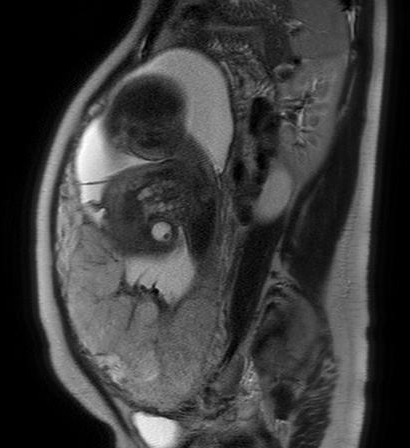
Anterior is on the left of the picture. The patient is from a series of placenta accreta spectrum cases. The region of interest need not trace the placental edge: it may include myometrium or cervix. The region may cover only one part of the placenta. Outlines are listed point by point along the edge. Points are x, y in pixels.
Placental MRI, sagittal, single-shot turbo spin echo (ssh-TSE).
{"placental region of interest": "outline 86,223 118,248 119,286 154,298 159,309 175,310 200,278 221,264 224,361 201,397 168,418 116,392 81,349 64,299 70,258"}
The region takes up about 10% of the picture's area. From top to bottom the region covers roughly 45% of the picture.